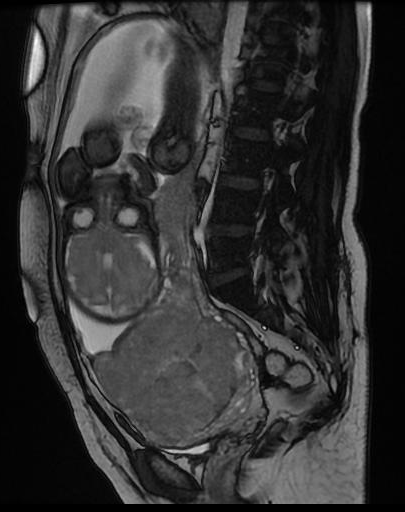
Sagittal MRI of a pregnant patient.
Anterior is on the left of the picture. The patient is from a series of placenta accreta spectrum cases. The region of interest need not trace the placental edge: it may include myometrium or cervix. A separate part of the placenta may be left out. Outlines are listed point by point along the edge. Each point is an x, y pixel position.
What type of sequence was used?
Balanced turbo field echo.
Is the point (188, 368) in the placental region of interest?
Yes, it is inside.
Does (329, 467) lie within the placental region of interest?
No.
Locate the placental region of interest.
Placental region of interest: outline 195,161 193,255 212,305 252,350 256,402 234,427 167,447 151,442 103,396 86,362 92,354 107,354 159,299 165,273 159,198.